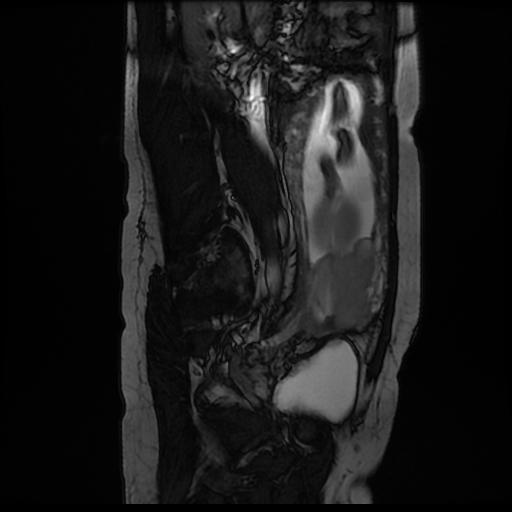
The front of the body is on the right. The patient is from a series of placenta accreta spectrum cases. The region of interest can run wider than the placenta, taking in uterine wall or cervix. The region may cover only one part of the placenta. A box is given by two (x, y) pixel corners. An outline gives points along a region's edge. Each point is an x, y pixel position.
MRI of the pelvis in pregnancy, sagittal plane, balanced steady-state free precession, slices from one side toward the other.
Image 1: region of interest for placenta accreta, box (298, 239)-(383, 338).
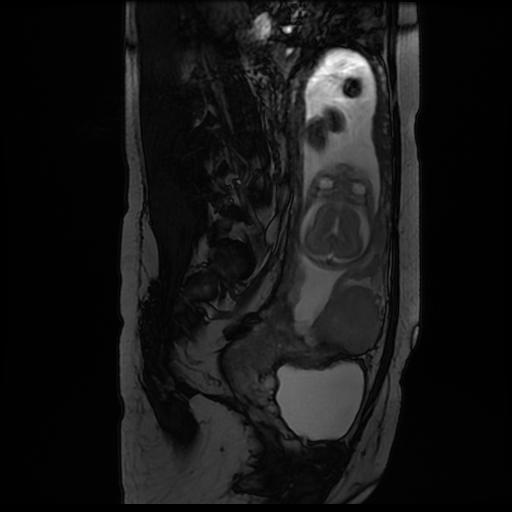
Image 2: region of interest, outline (298, 150) (284, 155) (282, 229) (274, 279) (263, 304) (227, 344) (220, 366) (236, 395) (270, 412) (278, 412) (274, 376) (279, 366) (331, 368) (348, 357) (366, 354) (376, 343) (386, 313) (386, 211) (375, 223) (371, 262) (339, 279) (310, 326) (319, 346) (305, 342) (295, 328) (292, 315) (303, 274) (296, 258) (295, 236) (301, 177).
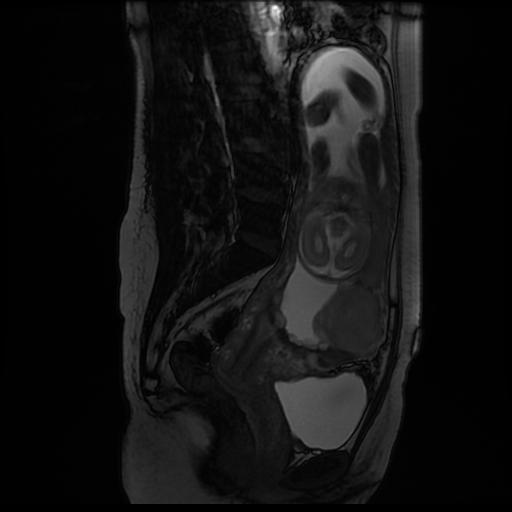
Image 3: region of interest, outline (305, 178) (296, 182) (289, 202) (280, 253) (222, 346) (219, 368) (241, 378) (338, 375) (368, 362) (386, 335) (397, 211) (397, 185) (387, 182) (373, 205) (369, 257) (355, 278) (321, 304) (313, 320) (315, 347) (288, 341) (281, 299) (296, 253) (294, 226).
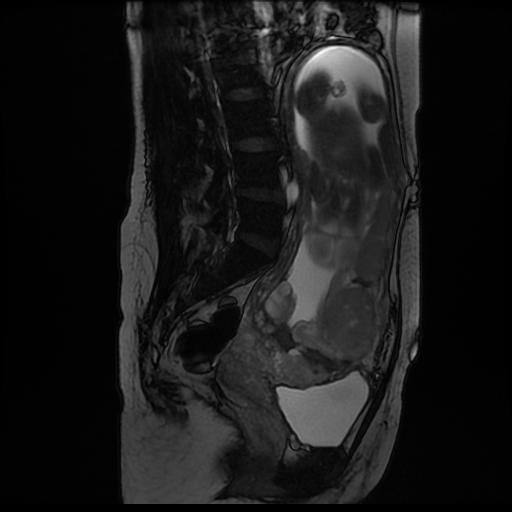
Image 4: region of interest, outline (295, 181) (283, 215) (282, 246) (256, 281) (242, 324) (221, 356) (222, 378) (234, 397) (254, 398) (279, 384) (302, 387) (331, 382) (354, 369) (366, 377) (376, 375) (392, 306) (389, 281) (401, 200) (393, 193) (382, 201) (359, 255) (330, 282) (318, 313) (286, 328) (295, 301) (287, 273) (307, 200).
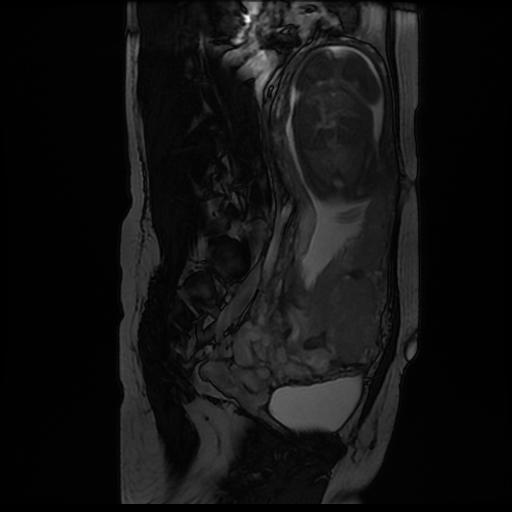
Image 5: region of interest, outline (395, 186) (375, 193) (357, 233) (310, 289) (298, 276) (299, 210) (285, 231) (263, 309) (218, 344) (199, 379) (248, 405) (281, 386) (362, 373) (376, 358) (383, 333).
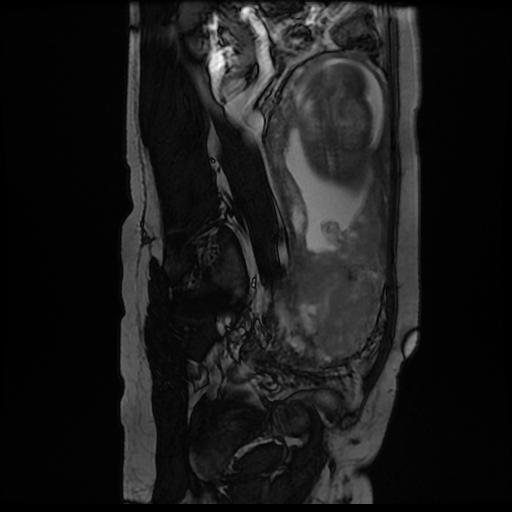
Image 6: region of interest, box (268, 165)-(386, 369).
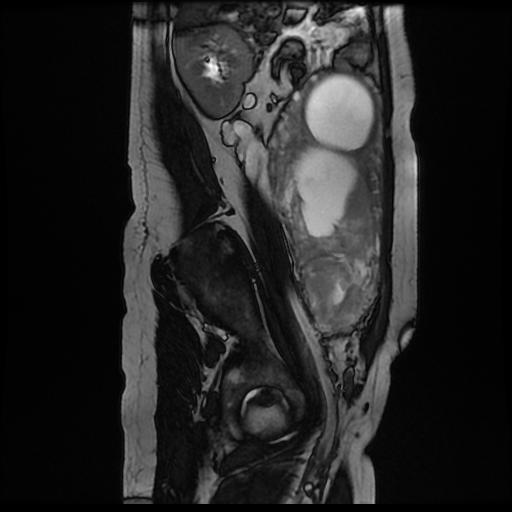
Image 7: region of interest, box (281, 180)-(378, 336).